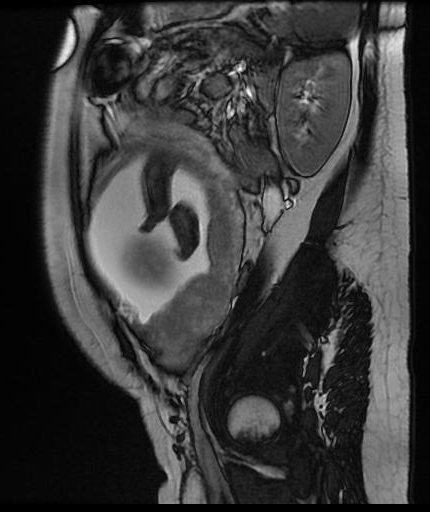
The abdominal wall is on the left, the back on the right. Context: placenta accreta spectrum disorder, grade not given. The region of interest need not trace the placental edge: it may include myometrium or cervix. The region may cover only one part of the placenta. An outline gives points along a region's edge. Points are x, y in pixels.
Placental MRI, sagittal, balanced SSFP.
Position of the placenta accreta region of interest: outline 204,140 234,181 245,230 232,297 220,322 187,365 174,370 153,354 132,328 149,320 197,276 211,271 209,206 202,176 185,150.
The region spans about 45% of the picture's height.